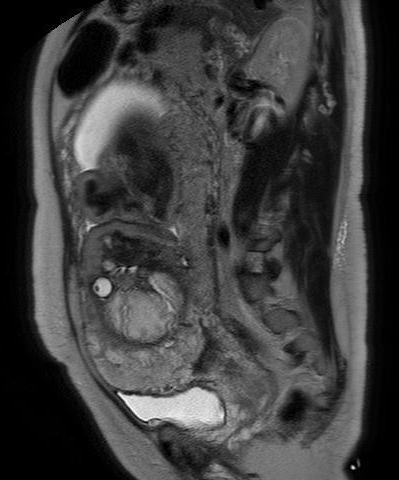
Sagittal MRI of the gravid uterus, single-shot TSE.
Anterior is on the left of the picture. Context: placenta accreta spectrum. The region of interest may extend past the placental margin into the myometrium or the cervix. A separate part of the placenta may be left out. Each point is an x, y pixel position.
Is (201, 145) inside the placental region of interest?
Yes.
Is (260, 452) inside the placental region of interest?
No, it lies outside the region.